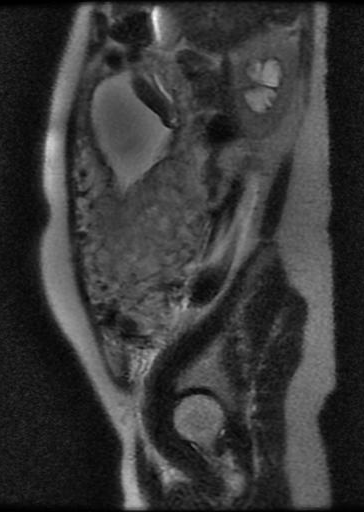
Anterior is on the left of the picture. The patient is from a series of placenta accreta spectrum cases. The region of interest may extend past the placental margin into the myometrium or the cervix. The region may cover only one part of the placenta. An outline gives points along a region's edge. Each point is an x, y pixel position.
Sagittal MRI of a pregnant patient, single-shot turbo spin echo.
Position of the placental region of interest: outline 172,67 191,82 207,127 205,241 186,271 179,312 163,334 145,335 116,320 110,306 94,307 87,293 73,238 75,161 84,118 122,199 169,159 180,137.
From top to bottom the region covers roughly 50% of the picture. It fills about 11% of the picture.